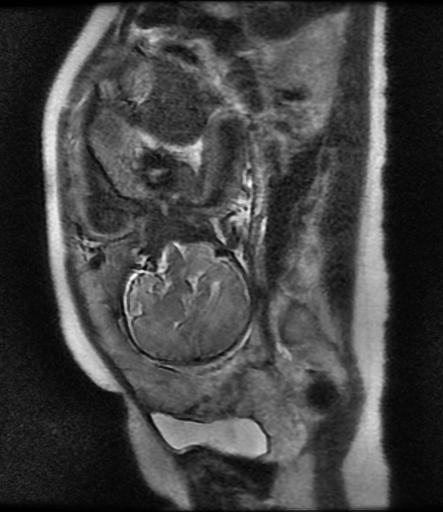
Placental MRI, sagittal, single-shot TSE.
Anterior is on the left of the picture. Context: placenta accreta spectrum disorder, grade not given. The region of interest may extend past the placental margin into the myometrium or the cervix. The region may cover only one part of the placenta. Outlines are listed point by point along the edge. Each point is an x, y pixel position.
The placenta accreta region of interest takes up about 5% of the picture's area. It spans about 35% of the picture's height.
Position of the placenta accreta region of interest: outline (75, 251) (96, 279) (135, 358) (158, 371) (187, 377) (214, 373) (252, 341) (258, 325) (267, 362) (281, 379) (289, 402) (260, 417) (199, 419) (148, 404) (101, 346) (79, 305) (71, 272) (71, 253).